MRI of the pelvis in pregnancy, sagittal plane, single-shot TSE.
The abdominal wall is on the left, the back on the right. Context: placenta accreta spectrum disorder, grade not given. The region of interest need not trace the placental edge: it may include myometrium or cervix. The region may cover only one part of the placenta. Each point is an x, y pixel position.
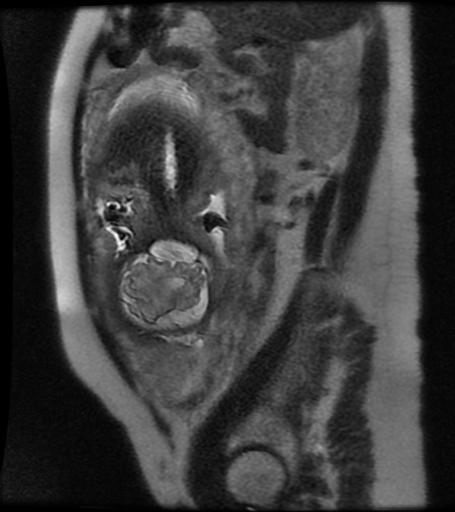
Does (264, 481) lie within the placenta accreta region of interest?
No, it is outside.
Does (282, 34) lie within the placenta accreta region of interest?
No.